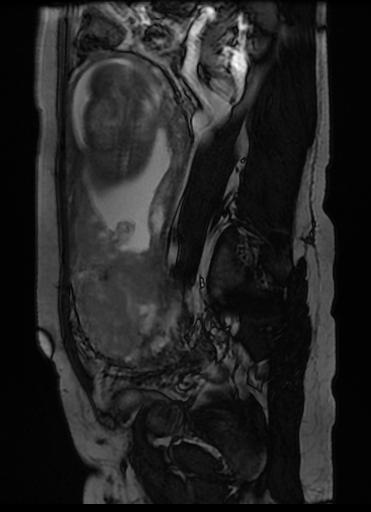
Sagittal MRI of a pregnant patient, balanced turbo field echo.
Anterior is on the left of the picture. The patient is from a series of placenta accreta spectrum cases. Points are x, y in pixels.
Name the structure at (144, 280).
Placenta.
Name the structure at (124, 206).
Amniotic fluid.
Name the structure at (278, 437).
Gluteal muscle.
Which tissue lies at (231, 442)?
Femoral head.
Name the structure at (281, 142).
Paraspinal muscle.